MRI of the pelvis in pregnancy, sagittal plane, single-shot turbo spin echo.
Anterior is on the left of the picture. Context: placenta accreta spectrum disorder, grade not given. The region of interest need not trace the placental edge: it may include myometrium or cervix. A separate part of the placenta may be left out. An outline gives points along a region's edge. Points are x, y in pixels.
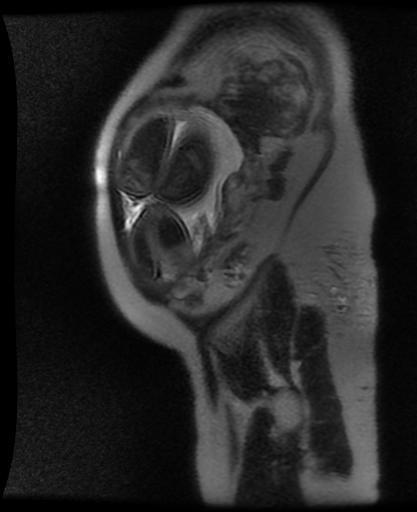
The region of interest for placenta accreta is at most about 35% as thick as it is long. It takes up about 1% of the picture's area.
Position of the region of interest for placenta accreta: outline 247,160 257,188 250,222 229,243 211,251 213,235 224,218 226,181.